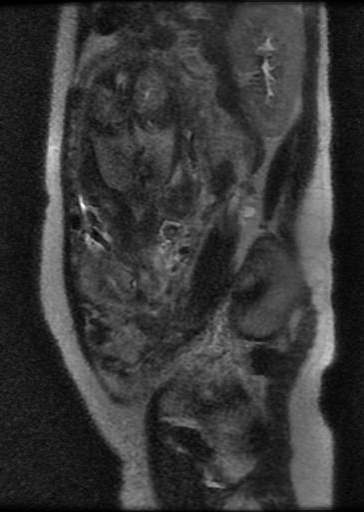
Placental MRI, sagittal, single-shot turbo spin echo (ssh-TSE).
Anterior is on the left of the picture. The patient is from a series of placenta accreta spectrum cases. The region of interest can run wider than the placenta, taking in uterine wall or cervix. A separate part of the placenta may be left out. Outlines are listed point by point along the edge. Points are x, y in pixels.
Position of the placental region of interest: outline 200,220 178,338 154,359 116,372 102,363 86,323 76,273 76,231 84,236 119,294 154,317 173,280 189,232.
The region takes up about 4% of the picture's area.